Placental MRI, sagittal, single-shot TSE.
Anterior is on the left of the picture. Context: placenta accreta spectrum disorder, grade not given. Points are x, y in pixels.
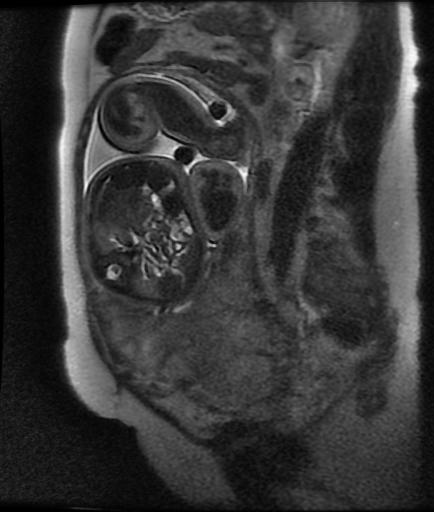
Maternal bowel: (112, 54).
Paraspinal muscle: (368, 83) and (354, 177).
Fetal limb: (175, 112).
Iliopsoas muscle: (303, 164).
Placenta: (262, 307).
Gluteal muscle: (387, 427).